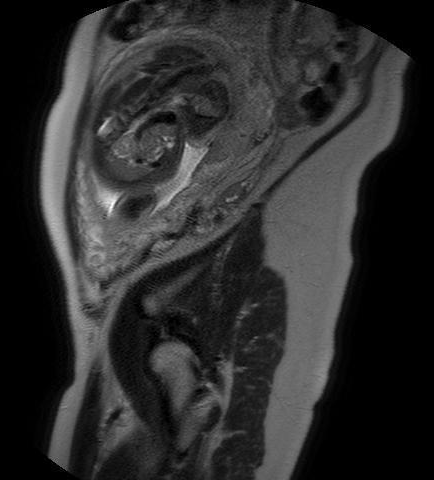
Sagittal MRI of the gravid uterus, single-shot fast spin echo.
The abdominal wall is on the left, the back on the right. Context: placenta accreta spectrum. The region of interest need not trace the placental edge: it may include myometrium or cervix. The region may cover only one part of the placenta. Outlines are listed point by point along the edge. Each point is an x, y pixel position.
Placenta accreta region of interest: outline 222,34 255,59 272,89 274,110 272,147 247,176 229,180 200,174 234,105 225,64 200,38.
- At its thickest the region measures about 35% of its long extent.